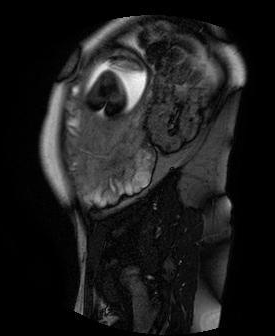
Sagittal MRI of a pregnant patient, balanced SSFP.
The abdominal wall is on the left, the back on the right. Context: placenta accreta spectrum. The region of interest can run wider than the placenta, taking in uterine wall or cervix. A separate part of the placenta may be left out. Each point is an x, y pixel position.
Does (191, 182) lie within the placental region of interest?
No.
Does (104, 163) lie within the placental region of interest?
Yes, it is inside.